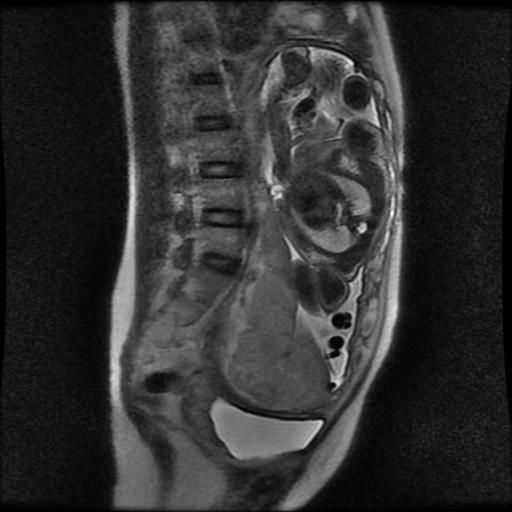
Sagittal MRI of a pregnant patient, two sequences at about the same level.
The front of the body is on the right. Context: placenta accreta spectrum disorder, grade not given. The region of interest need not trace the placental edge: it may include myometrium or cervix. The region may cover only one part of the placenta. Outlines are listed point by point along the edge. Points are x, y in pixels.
Image 1, single-shot turbo spin echo (ssh-TSE): region of interest for placenta accreta, outline 253,197 242,282 205,330 205,366 222,391 246,406 313,412 329,405 326,370 314,346 291,337 296,311 285,247 272,212.
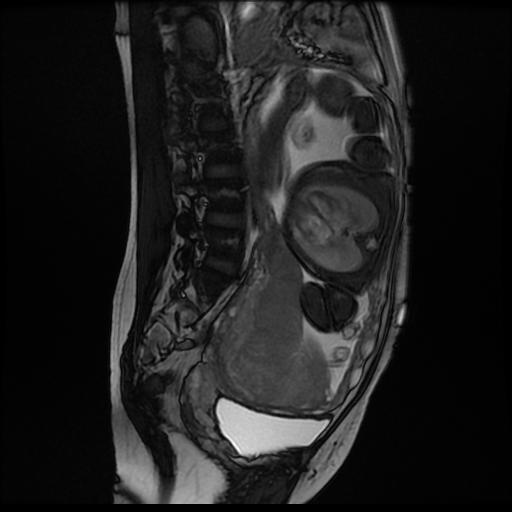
Image 2, balanced steady-state free precession: region of interest, outline 255,219 260,232 244,283 208,333 221,389 271,414 321,414 327,370 318,343 299,345 300,273 278,229.